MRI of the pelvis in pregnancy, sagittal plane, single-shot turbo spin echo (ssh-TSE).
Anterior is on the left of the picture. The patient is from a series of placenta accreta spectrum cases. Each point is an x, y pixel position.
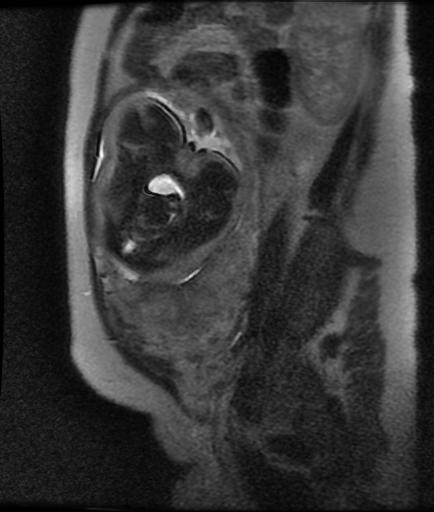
Maternal bowel: (214, 38) and (273, 67).
Fetal trunk: (209, 191).
Hip bone: (328, 279) and (273, 423).
Gluteal muscle: (363, 315) and (387, 463).
Iliopsoas muscle: (269, 324).
Placenta: (131, 329).